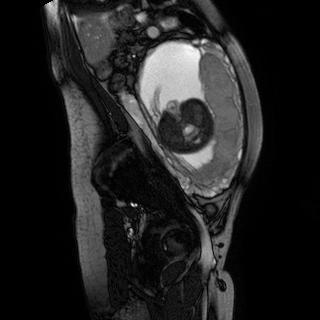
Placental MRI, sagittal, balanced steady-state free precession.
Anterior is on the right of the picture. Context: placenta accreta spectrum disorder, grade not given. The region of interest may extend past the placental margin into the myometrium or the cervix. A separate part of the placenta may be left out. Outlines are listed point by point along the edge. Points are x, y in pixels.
The region of interest for placenta accreta spans about 45% of the picture's height. It fills about 5% of the picture.
Region of interest for placenta accreta: outline 218,53 199,56 207,101 215,118 215,155 199,169 185,171 172,166 180,185 189,194 201,196 215,195 229,185 244,141 241,97 231,65.